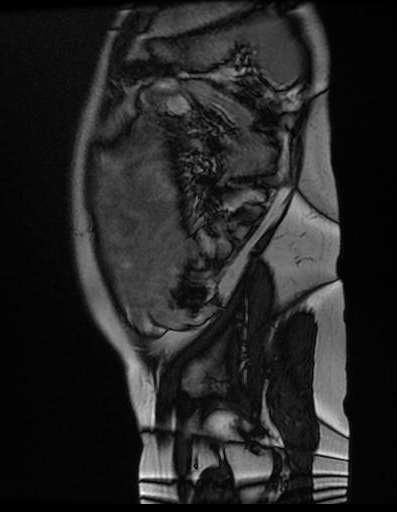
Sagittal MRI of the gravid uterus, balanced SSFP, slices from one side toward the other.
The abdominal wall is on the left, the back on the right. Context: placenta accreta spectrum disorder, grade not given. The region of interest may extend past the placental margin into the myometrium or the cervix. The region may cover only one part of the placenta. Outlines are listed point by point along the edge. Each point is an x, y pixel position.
Image 1: placenta accreta region of interest, outline 133,146 157,147 169,167 183,226 180,281 161,331 143,330 128,319 99,223 103,164.
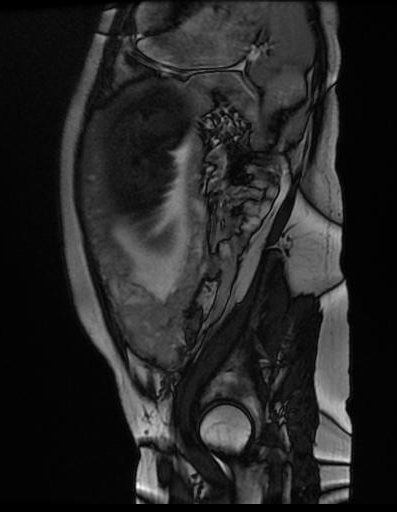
Image 2: region of interest, outline 101,108 101,179 114,210 107,227 123,245 129,278 138,281 156,301 168,301 184,265 188,248 187,157 198,135 206,262 202,279 183,309 180,331 185,346 182,362 175,369 159,368 134,354 101,292 89,245 83,190 87,142.
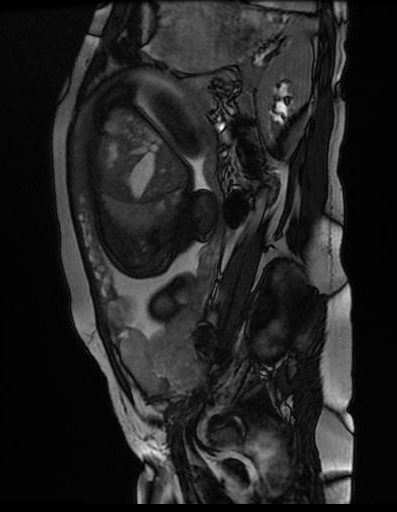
Image 3: region of interest, outline 210,244 221,245 214,289 192,334 208,361 203,369 207,381 191,392 151,397 128,374 117,351 107,312 112,285 119,296 135,299 135,314 123,325 136,329 144,338 166,328 173,315 192,302 200,254.
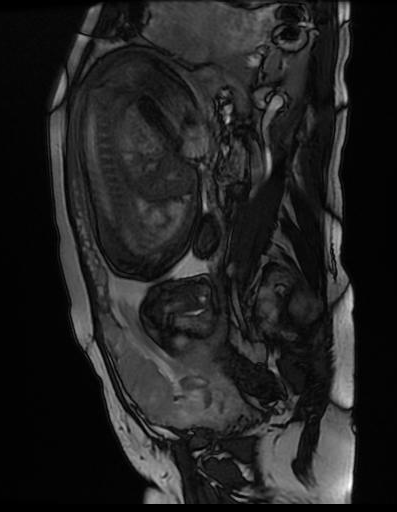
Image 4: region of interest, outline 104,280 111,317 132,349 154,365 178,398 183,393 169,360 185,347 209,341 216,333 222,316 217,286 221,282 226,337 215,353 234,389 255,409 244,425 170,428 142,411 126,391 101,334 100,288.
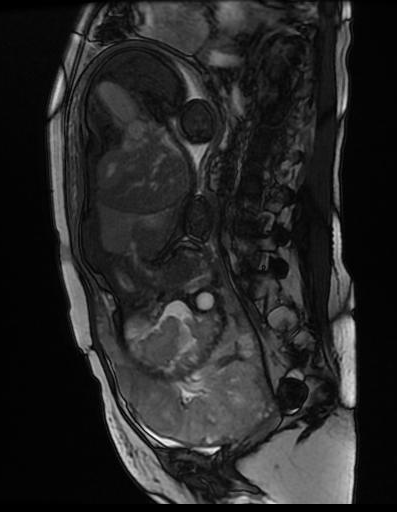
Image 5: region of interest, outline 229,283 255,328 280,418 254,442 186,448 144,424 119,391 101,341 96,306 99,297 119,347 133,365 159,383 177,388 180,402 186,406 202,392 201,371 223,341 230,313.
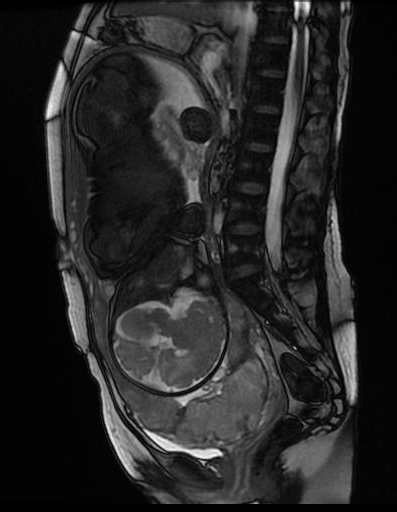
Image 6: region of interest, outline 95,279 109,296 105,330 116,371 133,387 178,405 222,382 230,335 222,287 228,290 260,322 288,398 284,414 242,454 188,448 151,432 121,398 101,356 94,335.
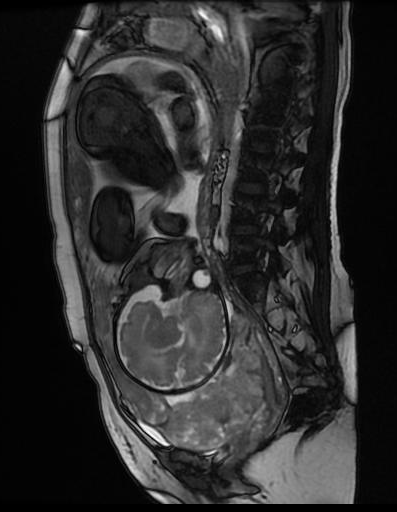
Image 7: region of interest, outline 97,269 109,288 109,342 115,360 139,388 170,405 194,400 197,391 220,376 239,296 250,306 262,322 290,391 276,427 262,444 238,450 189,450 167,441 128,411 95,332 93,279.
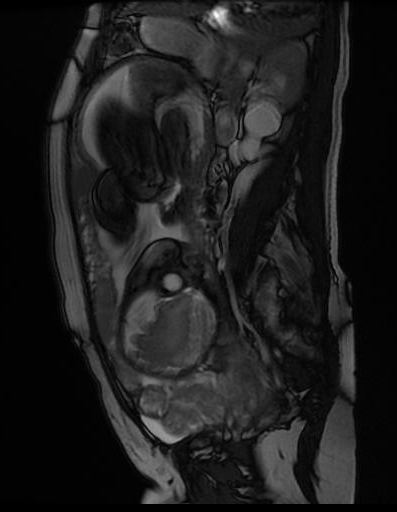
Image 8: region of interest, outline 100,272 112,281 111,334 116,355 142,385 148,387 182,387 194,382 208,367 222,335 224,310 220,287 242,335 267,370 270,392 277,404 274,416 256,428 226,425 174,436 166,432 159,419 146,417 135,410 113,371 97,330 92,285 95,274.
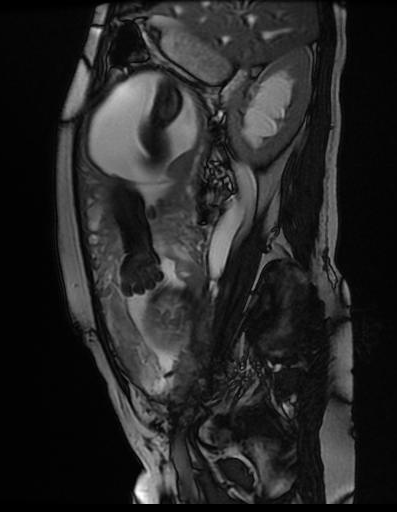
Image 9: region of interest, outline 193,175 196,228 206,239 206,263 216,307 208,359 186,394 166,405 142,394 114,359 95,272 93,237 103,215 116,228 122,300 158,370 170,383 173,362 195,339 195,288 174,267 172,254 158,241 154,227.
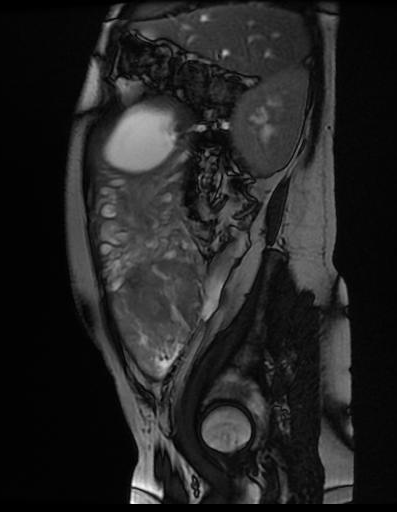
Image 10: region of interest, outline 150,258 174,258 203,273 194,336 161,378 137,365 111,300 111,288 131,266.